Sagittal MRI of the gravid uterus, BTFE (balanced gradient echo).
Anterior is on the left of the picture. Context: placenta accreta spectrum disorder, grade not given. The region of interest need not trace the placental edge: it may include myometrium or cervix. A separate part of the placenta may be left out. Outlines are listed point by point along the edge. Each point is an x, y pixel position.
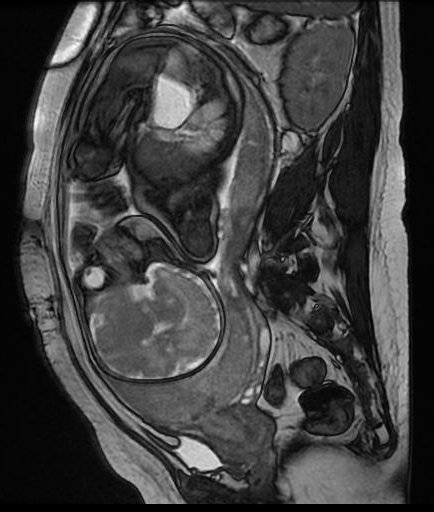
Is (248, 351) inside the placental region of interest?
Yes, it is inside.
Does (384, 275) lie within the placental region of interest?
No, it is outside.
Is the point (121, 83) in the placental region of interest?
No, it is outside.
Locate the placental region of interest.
Placental region of interest: outline 258,90 276,130 274,158 254,231 237,269 268,325 267,364 257,405 272,420 273,432 272,445 248,459 222,447 203,428 175,429 140,418 102,376 132,385 164,386 193,379 215,368 226,356 230,316 220,279 225,250 234,233 229,210 233,178 250,96.